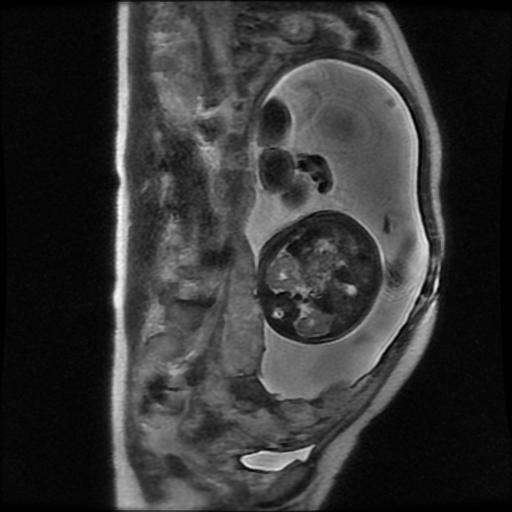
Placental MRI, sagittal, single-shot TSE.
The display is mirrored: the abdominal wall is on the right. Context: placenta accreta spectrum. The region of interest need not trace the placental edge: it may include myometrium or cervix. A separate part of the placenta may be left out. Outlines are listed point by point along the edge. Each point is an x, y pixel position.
From top to bottom the placental region of interest covers roughly 55% of the picture.
{"placental region of interest": "outline 244,174 237,266 227,321 215,342 206,375 194,391 181,437 197,449 214,452 290,451 314,443 349,416 365,399 385,363 355,386 331,388 314,402 273,398 262,385 258,375 262,317 252,291 252,266 242,242 251,187"}